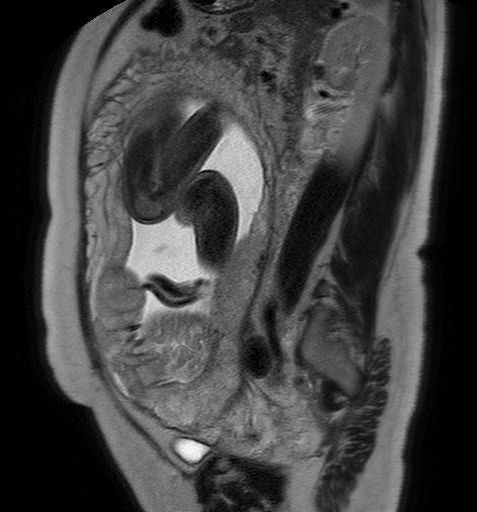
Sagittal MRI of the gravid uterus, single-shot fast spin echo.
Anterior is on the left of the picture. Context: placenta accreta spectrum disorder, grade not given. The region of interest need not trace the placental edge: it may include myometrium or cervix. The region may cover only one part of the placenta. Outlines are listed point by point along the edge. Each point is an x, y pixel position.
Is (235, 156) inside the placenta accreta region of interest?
No, it lies outside the region.
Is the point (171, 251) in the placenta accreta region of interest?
No, it is outside.
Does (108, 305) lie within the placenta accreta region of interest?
Yes, it lies within the region.
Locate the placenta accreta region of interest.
Placenta accreta region of interest: outline (274, 177) (267, 236) (241, 330) (238, 398) (206, 429) (174, 428) (134, 402) (103, 369) (89, 324) (86, 288) (97, 236) (113, 217) (127, 212) (125, 268) (133, 275) (142, 302) (128, 359) (142, 379) (160, 385) (186, 385) (211, 367) (216, 283) (233, 250) (249, 235) (261, 214).